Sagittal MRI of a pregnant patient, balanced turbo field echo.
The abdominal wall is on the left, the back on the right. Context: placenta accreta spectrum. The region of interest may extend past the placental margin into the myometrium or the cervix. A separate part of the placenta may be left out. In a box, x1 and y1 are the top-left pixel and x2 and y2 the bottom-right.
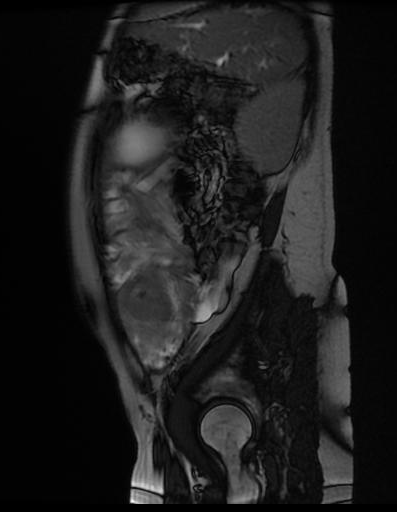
Placenta accreta region of interest: box x1=115 y1=265 x2=196 y2=366.
The region takes up about 3% of the picture's area.